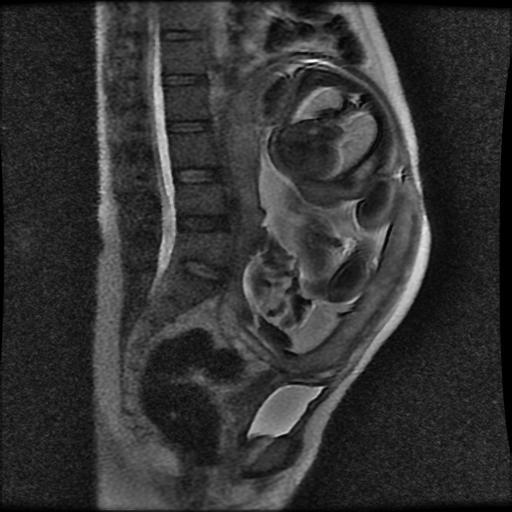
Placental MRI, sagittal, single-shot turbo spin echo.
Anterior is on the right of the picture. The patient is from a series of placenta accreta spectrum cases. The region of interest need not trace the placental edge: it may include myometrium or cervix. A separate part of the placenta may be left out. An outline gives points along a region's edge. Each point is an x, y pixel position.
Position of the region of interest for placenta accreta: outline 246,83 227,104 222,134 238,226 235,261 218,304 220,325 246,366 234,384 221,385 215,391 230,409 238,411 281,383 325,378 337,368 386,302 399,278 411,238 406,196 401,197 379,269 369,281 362,301 327,341 314,352 291,355 260,340 249,326 237,284 242,259 260,223 254,185 257,124 251,113.
- The region fills about 5% of the picture.
- From top to bottom the region covers roughly 65% of the picture.